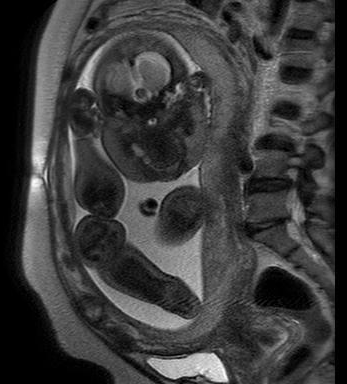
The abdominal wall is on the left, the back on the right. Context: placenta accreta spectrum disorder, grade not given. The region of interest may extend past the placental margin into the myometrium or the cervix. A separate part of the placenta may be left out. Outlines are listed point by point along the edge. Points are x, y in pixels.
Sagittal MRI of a pregnant patient, single-shot turbo spin echo (ssh-TSE).
Position of the region of interest for placenta accreta: outline 162,7 214,28 241,63 249,100 235,152 238,211 243,239 255,258 245,295 250,305 296,326 294,343 260,373 238,367 210,345 204,233 213,201 202,170 214,83 175,38 149,26 147,16.
From top to bottom the region covers roughly 95% of the picture.